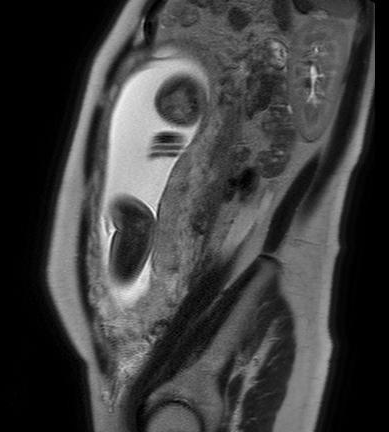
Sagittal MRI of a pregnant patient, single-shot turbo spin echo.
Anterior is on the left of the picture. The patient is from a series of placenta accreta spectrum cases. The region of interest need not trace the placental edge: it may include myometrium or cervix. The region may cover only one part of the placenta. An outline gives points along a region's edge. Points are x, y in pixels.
Region of interest for placenta accreta: outline 204,138 221,138 232,144 194,270 171,317 157,334 140,345 113,340 94,307 125,311 149,293 159,209 167,182 178,159.
The region takes up about 6% of the picture's area. From top to bottom the region covers roughly 50% of the picture.